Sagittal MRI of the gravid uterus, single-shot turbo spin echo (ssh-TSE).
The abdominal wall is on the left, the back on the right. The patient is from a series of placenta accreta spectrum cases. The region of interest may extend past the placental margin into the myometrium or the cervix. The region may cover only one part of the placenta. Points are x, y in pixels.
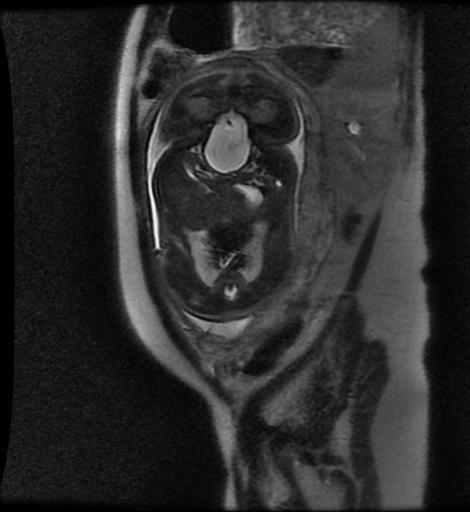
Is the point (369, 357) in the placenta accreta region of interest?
No.
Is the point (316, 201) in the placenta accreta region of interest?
Yes, it is inside.
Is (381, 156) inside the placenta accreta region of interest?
No.